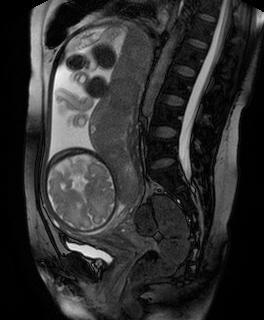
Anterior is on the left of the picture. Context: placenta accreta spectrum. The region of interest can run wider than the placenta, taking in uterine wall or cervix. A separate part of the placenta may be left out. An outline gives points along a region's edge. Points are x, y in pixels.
Sagittal MRI of the gravid uterus, balanced turbo field echo.
Measurements: From top to bottom the placental region of interest covers roughly 75% of the picture.
Placental region of interest: outline (135, 22) (152, 32) (156, 50) (138, 112) (143, 197) (133, 210) (131, 221) (138, 234) (153, 238) (153, 242) (146, 251) (129, 257) (87, 239) (99, 233) (125, 207) (117, 190) (115, 174) (90, 134) (90, 124) (98, 103) (109, 89) (129, 25).